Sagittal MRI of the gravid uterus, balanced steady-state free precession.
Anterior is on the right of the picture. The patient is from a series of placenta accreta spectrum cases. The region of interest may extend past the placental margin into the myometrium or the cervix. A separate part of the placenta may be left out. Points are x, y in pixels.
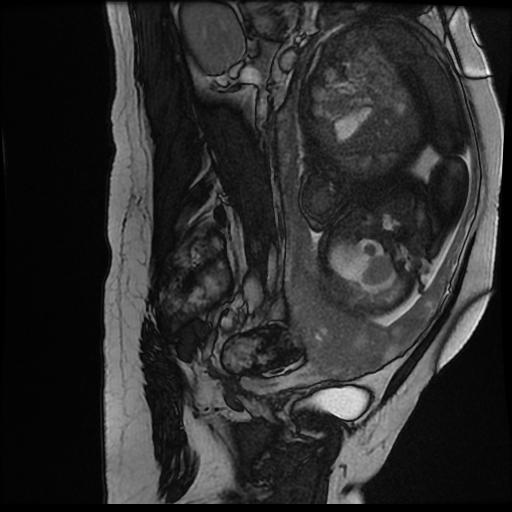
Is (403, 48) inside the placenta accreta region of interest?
No, it lies outside the region.
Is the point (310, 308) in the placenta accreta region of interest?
Yes, it is inside.
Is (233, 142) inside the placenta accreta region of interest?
No.